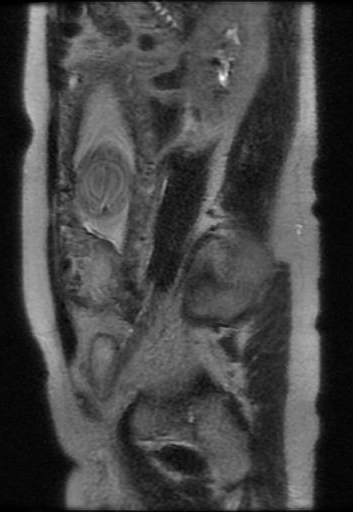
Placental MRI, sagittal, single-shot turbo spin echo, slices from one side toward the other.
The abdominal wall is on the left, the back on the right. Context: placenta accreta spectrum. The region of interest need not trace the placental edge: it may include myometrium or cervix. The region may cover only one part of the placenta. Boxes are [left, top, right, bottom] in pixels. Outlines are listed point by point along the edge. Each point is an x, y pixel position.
Image 1: region of interest for placenta accreta, outline 137,158 156,163 146,281 142,303 130,319 107,306 91,307 67,299 59,284 57,212 59,194 70,197 75,216 92,238 121,253 130,238.
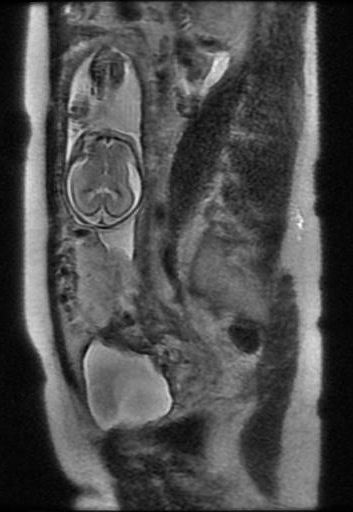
Image 2: region of interest, outline 161,87 169,132 165,196 154,209 159,226 157,251 190,322 210,346 219,367 207,390 198,393 177,394 151,355 105,345 91,332 78,332 64,318 59,302 58,227 89,229 98,243 122,251 132,263 146,179 144,100.
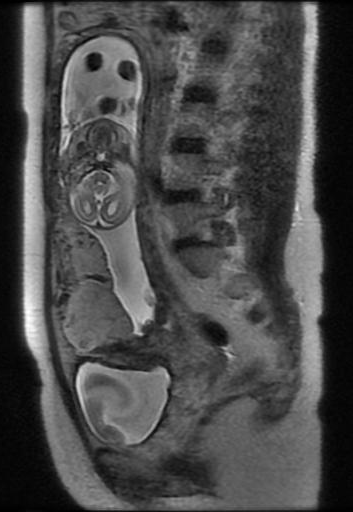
Image 3: region of interest, outline 50,182 104,256 111,273 108,289 122,306 135,335 150,330 155,315 136,212 146,201 174,289 200,320 216,358 178,373 165,364 132,366 80,358 63,324 57,297 56,238 48,210.
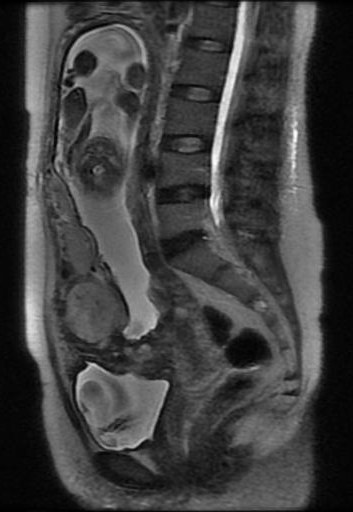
Image 4: region of interest, outline 52,162 77,218 94,236 100,257 123,297 127,316 119,334 134,341 158,325 158,306 148,297 151,274 126,203 129,184 137,180 143,187 159,256 193,295 217,346 222,369 212,385 196,390 182,387 166,374 137,375 110,369 96,360 85,361 62,333 56,304 57,249 46,192 46,171.
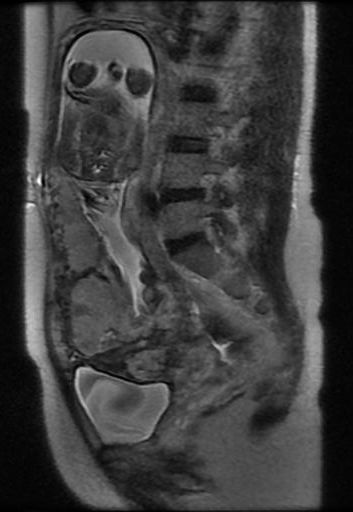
Image 5: region of interest, outline 158,112 163,147 153,182 154,220 197,321 216,352 213,375 192,389 180,390 92,367 69,354 54,314 53,249 45,186 57,169 76,191 134,314 143,312 142,275 148,260 123,228 121,211 124,189 143,159 149,124.
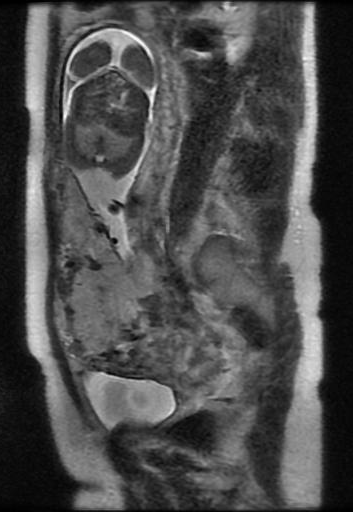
Image 6: region of interest, outline 158,45 186,87 165,182 166,239 179,272 223,335 228,359 220,384 196,401 182,401 153,378 86,367 57,332 59,172 82,189 126,265 132,252 127,207 153,142.
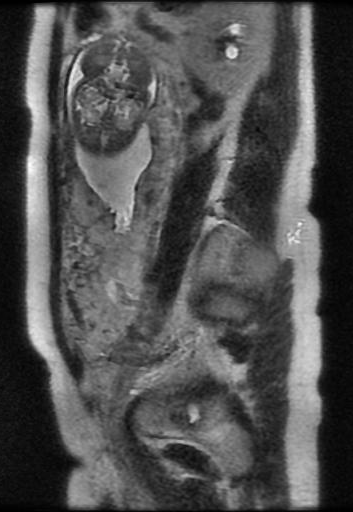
Image 7: region of interest, outline 160,73 180,149 158,242 120,345 107,358 83,354 68,337 63,310 64,178 73,163 111,218 128,217 152,151 148,116.
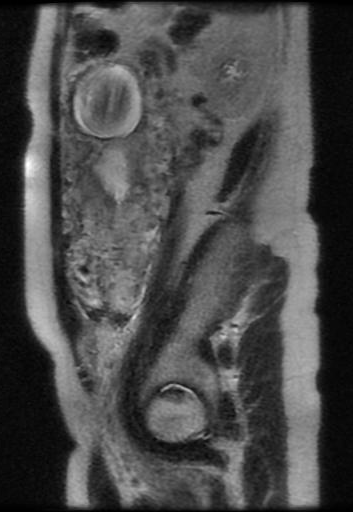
Image 8: region of interest, box [61, 118, 170, 316].
The region is largest on image 6.